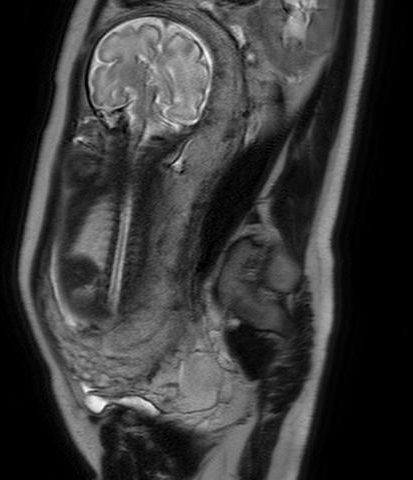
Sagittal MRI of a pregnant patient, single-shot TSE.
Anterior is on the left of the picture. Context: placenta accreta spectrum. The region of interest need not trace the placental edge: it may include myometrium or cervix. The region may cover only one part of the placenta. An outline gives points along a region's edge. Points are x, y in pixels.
{"placental region of interest": "outline 172,3 206,13 233,43 247,113 242,140 203,222 194,261 196,304 176,363 146,390 108,391 67,365 82,342 132,315 147,298 168,227 170,188 208,119 222,77 209,37 181,16 145,5"}
The region spans about 80% of the picture's height. At its thickest the region measures about 20% of its long extent.